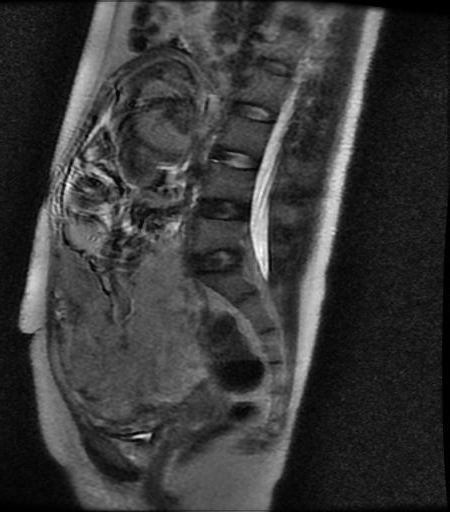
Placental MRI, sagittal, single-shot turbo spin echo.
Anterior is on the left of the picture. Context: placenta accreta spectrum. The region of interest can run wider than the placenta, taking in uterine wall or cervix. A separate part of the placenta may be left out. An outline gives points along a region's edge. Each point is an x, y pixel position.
The region of interest for placenta accreta fills about 9% of the picture.
Region of interest for placenta accreta: outline (185, 224) (202, 298) (202, 365) (222, 399) (218, 417) (198, 426) (154, 414) (108, 422) (89, 412) (64, 369) (55, 314) (56, 239) (97, 279) (122, 326) (134, 312) (138, 270).